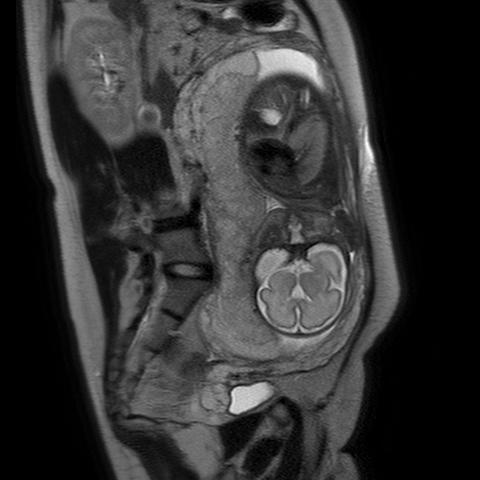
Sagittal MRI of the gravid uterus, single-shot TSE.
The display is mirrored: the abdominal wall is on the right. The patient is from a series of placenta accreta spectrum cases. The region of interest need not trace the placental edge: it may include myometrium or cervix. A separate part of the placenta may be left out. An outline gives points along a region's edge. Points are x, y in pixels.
The placenta accreta region of interest fills about 7% of the picture. From top to bottom the region covers roughly 70% of the picture.
Position of the placenta accreta region of interest: outline (231, 42) (209, 52) (194, 69) (181, 87) (175, 110) (176, 143) (186, 161) (197, 165) (206, 178) (204, 199) (219, 260) (219, 283) (206, 298) (200, 327) (212, 353) (229, 365) (253, 372) (288, 372) (292, 371) (280, 347) (258, 316) (242, 267) (246, 241) (263, 198) (239, 173) (234, 141) (242, 105) (253, 83) (253, 54) (244, 45).